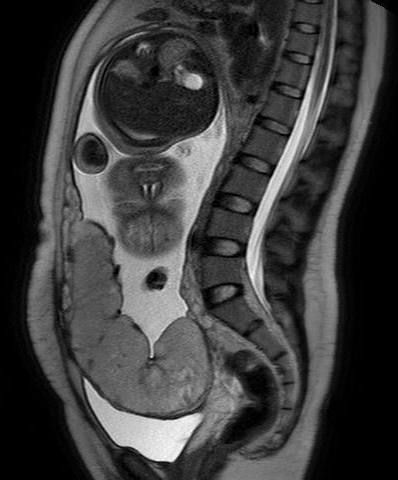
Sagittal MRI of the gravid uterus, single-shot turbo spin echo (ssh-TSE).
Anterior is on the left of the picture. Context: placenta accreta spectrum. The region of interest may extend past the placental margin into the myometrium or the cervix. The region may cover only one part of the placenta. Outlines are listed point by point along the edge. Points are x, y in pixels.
Region of interest for placenta accreta: outline 70,219 87,219 108,238 119,290 117,314 144,335 149,363 157,360 155,343 168,328 195,310 208,314 222,359 221,383 209,403 175,417 125,411 81,372 59,318 63,227.
The region spans about 40% of the picture's height.